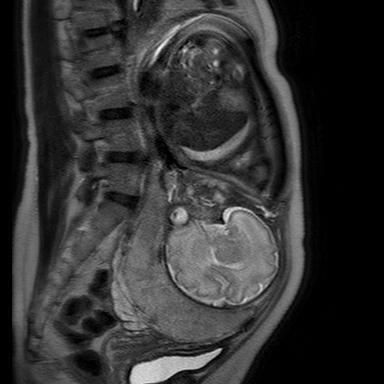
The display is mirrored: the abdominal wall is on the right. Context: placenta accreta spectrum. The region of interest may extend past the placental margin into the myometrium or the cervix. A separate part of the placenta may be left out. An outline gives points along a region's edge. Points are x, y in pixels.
Placental MRI, sagittal.
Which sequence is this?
Single-shot turbo spin echo (ssh-TSE).
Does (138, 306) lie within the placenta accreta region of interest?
Yes.
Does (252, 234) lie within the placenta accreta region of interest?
No, it lies outside the region.
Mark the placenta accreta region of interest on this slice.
Placenta accreta region of interest: outline (155, 166) (147, 168) (143, 195) (112, 255) (112, 307) (123, 329) (107, 339) (109, 358) (205, 347) (244, 330) (255, 313) (254, 307) (232, 312) (196, 307) (168, 285) (157, 261) (163, 196).